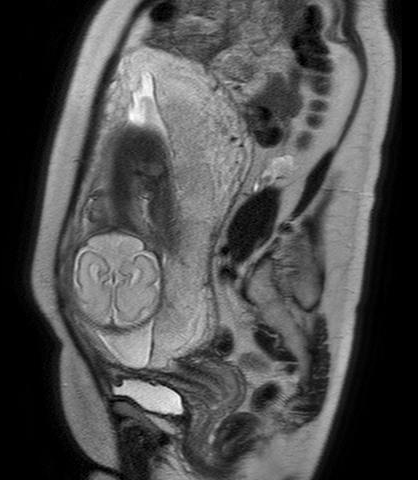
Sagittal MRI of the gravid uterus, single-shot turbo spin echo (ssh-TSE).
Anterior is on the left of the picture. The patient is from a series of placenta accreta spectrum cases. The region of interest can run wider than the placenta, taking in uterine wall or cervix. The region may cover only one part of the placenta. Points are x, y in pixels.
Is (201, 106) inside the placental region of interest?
Yes, it lies within the region.
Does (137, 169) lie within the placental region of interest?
No, it is outside.
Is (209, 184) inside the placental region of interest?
Yes.